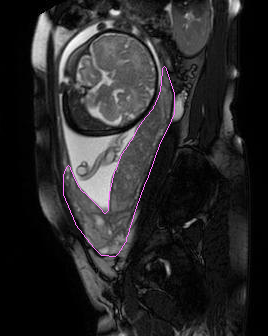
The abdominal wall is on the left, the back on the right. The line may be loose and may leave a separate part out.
Sagittal MRI of a pregnant patient, balanced SSFP, with an outline drawn in.
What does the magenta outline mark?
The placenta accreta region of interest. It spans about 55% of the picture's height.